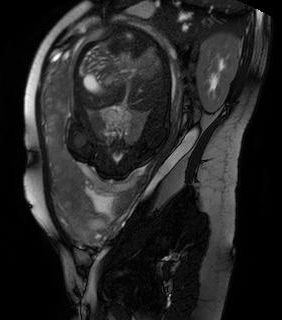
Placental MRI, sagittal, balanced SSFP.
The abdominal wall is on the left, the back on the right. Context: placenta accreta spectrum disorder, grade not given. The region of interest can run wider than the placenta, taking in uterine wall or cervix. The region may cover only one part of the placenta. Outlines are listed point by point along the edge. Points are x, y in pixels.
The region of interest for placenta accreta takes up about 6% of the picture's area. It is at most about 20% as thick as it is long.
{"region of interest for placenta accreta": "outline 66,50 70,54 66,85 67,115 62,126 63,146 82,178 82,188 92,211 111,223 106,241 99,245 86,246 84,249 71,239 54,215 51,177 41,121 42,78 49,65"}